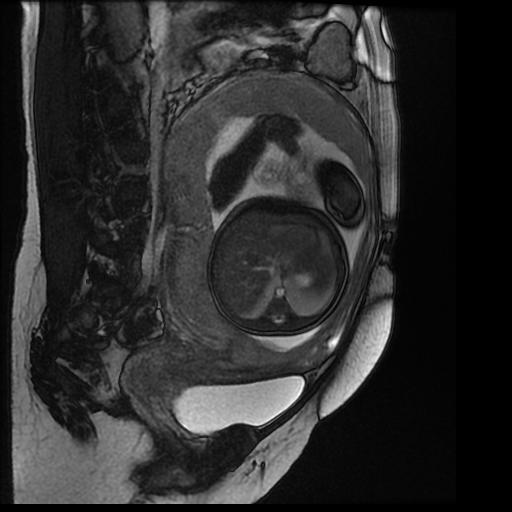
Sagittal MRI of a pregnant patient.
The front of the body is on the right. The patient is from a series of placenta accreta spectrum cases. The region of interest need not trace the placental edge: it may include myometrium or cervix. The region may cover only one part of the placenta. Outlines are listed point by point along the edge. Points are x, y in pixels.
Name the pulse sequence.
Balanced turbo field echo.
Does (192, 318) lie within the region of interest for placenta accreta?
Yes, it is inside.
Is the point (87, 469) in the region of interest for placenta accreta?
No, it lies outside the region.
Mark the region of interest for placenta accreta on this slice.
Region of interest for placenta accreta: outline 285,68 230,75 194,100 170,128 160,175 170,223 164,255 170,337 126,359 119,383 135,402 163,407 188,386 301,372 328,357 346,331 342,305 323,329 296,350 266,351 227,327 214,310 208,291 206,251 211,224 204,158 226,119 267,110 300,117 347,153 369,193 379,199 372,141 354,108 331,86.